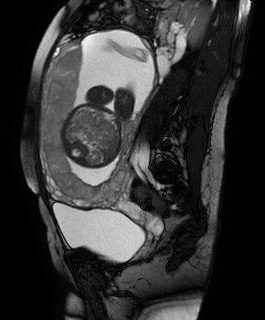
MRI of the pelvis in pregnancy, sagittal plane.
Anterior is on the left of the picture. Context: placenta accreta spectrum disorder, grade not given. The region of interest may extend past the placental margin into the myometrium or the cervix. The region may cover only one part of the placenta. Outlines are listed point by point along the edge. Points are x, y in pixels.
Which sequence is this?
Balanced turbo field echo.
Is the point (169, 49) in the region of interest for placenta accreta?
No.
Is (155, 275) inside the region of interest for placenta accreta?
No.
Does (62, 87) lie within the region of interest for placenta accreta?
Yes.
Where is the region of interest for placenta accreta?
Region of interest for placenta accreta: outline (71, 47) (78, 47) (76, 87) (61, 122) (59, 146) (70, 171) (88, 185) (101, 185) (111, 177) (116, 168) (127, 122) (131, 119) (137, 121) (134, 145) (128, 158) (129, 187) (122, 210) (82, 210) (73, 207) (55, 199) (44, 180) (40, 153) (42, 80) (50, 60) (62, 49).